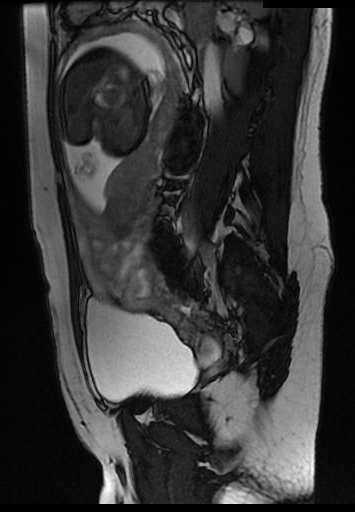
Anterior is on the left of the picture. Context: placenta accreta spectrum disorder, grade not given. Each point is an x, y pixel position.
Placental MRI, sagittal, balanced steady-state free precession.
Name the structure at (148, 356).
Maternal bladder.
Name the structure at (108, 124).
Fetal trunk.
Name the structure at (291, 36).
Paraspinal muscle.
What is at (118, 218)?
Placenta.
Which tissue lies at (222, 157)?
Iliopsoas muscle.